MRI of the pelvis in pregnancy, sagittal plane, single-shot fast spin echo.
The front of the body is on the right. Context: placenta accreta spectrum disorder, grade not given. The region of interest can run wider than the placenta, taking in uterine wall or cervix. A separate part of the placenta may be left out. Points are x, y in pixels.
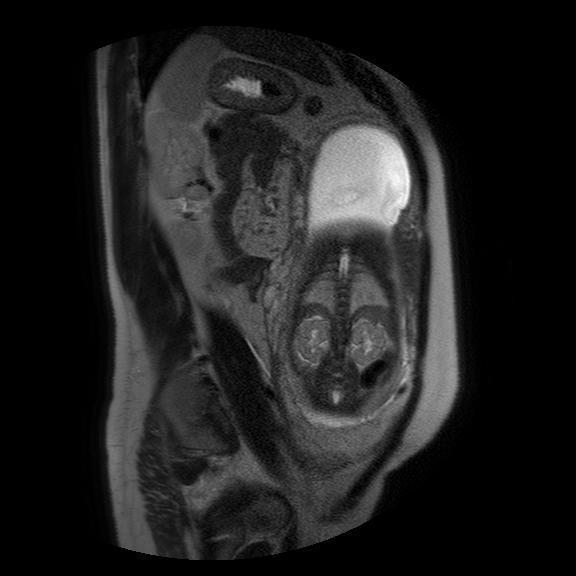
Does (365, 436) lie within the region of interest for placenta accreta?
Yes, it lies within the region.
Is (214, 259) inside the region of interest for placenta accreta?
No.